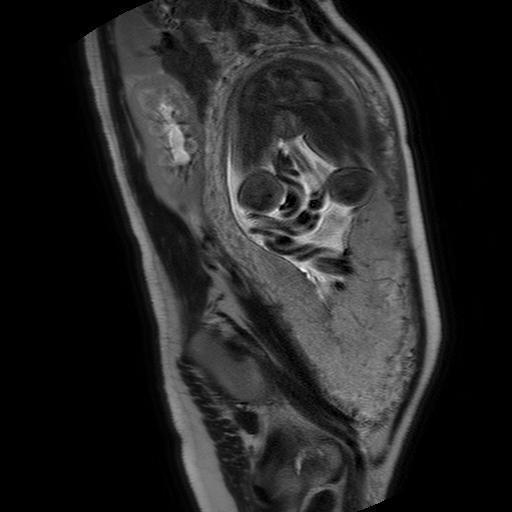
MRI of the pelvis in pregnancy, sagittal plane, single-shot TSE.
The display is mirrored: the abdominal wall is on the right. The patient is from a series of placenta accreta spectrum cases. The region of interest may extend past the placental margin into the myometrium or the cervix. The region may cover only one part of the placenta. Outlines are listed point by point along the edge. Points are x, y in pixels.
- The placental region of interest takes up about 8% of the picture's area.
Placental region of interest: outline 379,172 374,194 351,226 349,243 357,255 352,281 330,311 302,271 244,241 328,397 372,427 396,412 415,368 403,204.